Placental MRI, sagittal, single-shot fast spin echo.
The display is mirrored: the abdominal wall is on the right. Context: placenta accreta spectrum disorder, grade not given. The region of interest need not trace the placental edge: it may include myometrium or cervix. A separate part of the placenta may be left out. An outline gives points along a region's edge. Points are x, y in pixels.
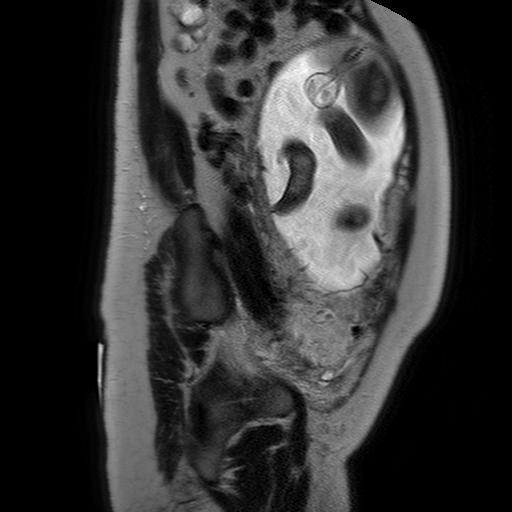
- The placenta accreta region of interest takes up about 4% of the picture's area.
Placenta accreta region of interest: outline 399,190 387,193 380,264 346,291 315,290 269,211 255,210 282,305 274,331 259,344 261,361 317,376 341,362 380,302.